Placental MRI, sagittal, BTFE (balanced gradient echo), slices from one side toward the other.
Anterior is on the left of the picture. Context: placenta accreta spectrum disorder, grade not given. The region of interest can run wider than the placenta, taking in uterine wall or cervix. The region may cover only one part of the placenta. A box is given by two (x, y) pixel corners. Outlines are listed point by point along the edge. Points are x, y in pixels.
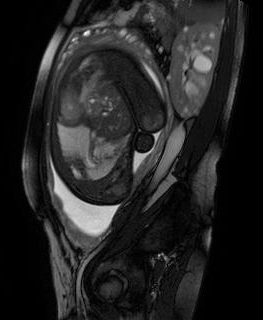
Image 1: placenta accreta region of interest, outline (48, 157) (51, 172) (51, 188) (53, 193) (59, 197) (62, 203) (62, 210) (64, 215) (71, 220) (81, 232) (84, 233) (93, 236) (99, 236) (106, 229) (100, 236) (95, 246) (91, 249) (85, 248) (73, 239) (64, 229) (62, 222) (54, 207) (49, 191) (47, 169).
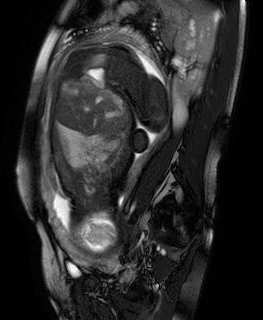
Image 2: region of interest, outline (45, 130) (47, 138) (47, 155) (55, 185) (52, 195) (52, 205) (56, 218) (69, 244) (79, 252) (89, 256) (103, 257) (114, 254) (118, 249) (117, 262) (110, 268) (102, 268) (81, 263) (70, 255) (63, 247) (51, 226) (42, 194) (40, 179) (42, 135).
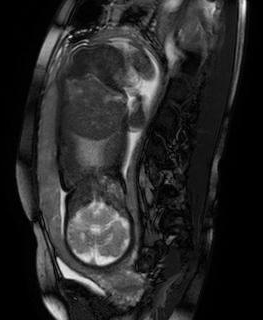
Image 3: region of interest, outline (53, 79) (55, 79) (56, 85) (53, 153) (59, 200) (59, 236) (62, 245) (65, 252) (84, 268) (102, 270) (127, 267) (138, 275) (141, 287) (113, 290) (101, 287) (92, 278) (82, 275) (66, 264) (48, 236) (42, 218) (38, 194) (37, 154) (42, 99) (45, 88).
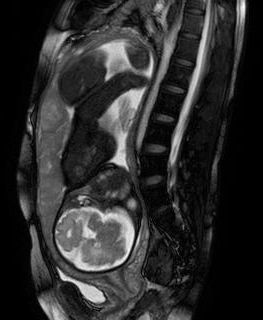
Image 4: region of interest, outline (52, 76) (68, 121) (60, 145) (61, 196) (50, 230) (51, 243) (65, 264) (85, 274) (117, 272) (138, 262) (142, 284) (139, 296) (132, 300) (113, 300) (104, 290) (67, 275) (51, 252) (39, 217) (36, 145) (41, 96).
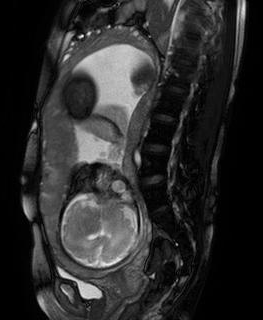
Image 5: region of interest, outline (69, 71) (70, 74) (62, 84) (60, 93) (71, 122) (75, 159) (68, 171) (66, 186) (61, 199) (56, 228) (57, 241) (65, 258) (76, 265) (96, 271) (121, 268) (143, 253) (139, 287) (134, 294) (123, 302) (103, 287) (97, 286) (88, 280) (84, 281) (65, 270) (45, 231) (40, 197) (42, 114) (50, 94) (60, 79).
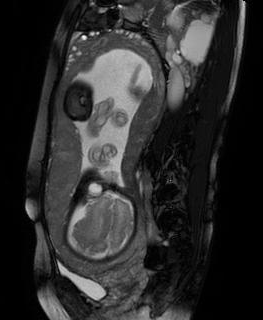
Image 6: region of interest, outline (73, 45) (89, 53) (92, 61) (86, 68) (74, 69) (62, 99) (64, 113) (78, 132) (80, 148) (78, 176) (69, 192) (62, 237) (66, 250) (82, 261) (114, 260) (130, 244) (138, 225) (138, 211) (133, 190) (124, 177) (122, 159) (151, 85) (163, 92) (160, 114) (133, 169) (145, 229) (144, 280) (130, 295) (113, 295) (99, 281) (71, 271) (55, 253) (44, 214) (56, 92).
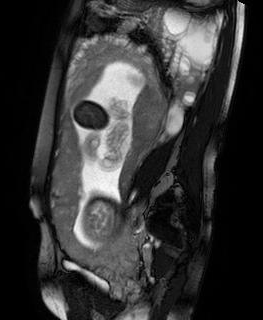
Image 7: region of interest, outline (78, 47) (88, 56) (99, 61) (103, 67) (92, 86) (69, 105) (69, 117) (79, 152) (81, 168) (80, 175) (75, 183) (78, 202) (71, 226) (71, 235) (75, 242) (82, 247) (94, 248) (101, 244) (108, 245) (114, 242) (129, 228) (135, 262) (117, 277) (111, 279) (99, 276) (93, 271) (82, 267) (63, 248) (55, 230) (50, 204) (54, 168) (59, 151) (60, 107) (66, 87) (70, 56).
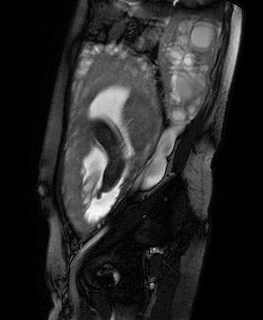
Image 8: region of interest, outline (81, 75) (97, 88) (86, 115) (86, 132) (92, 144) (80, 158) (78, 177) (81, 212) (88, 223) (108, 214) (131, 173) (130, 157) (135, 151) (123, 110) (135, 87) (153, 91) (160, 115) (148, 159) (106, 217) (87, 233) (78, 232) (68, 219) (61, 179) (73, 86).
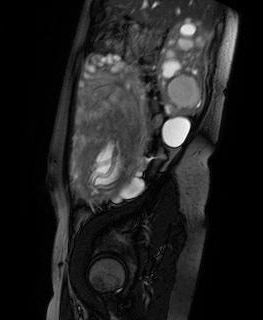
Image 9: region of interest, box (70, 108)-(144, 203).
The region is largest on image 6.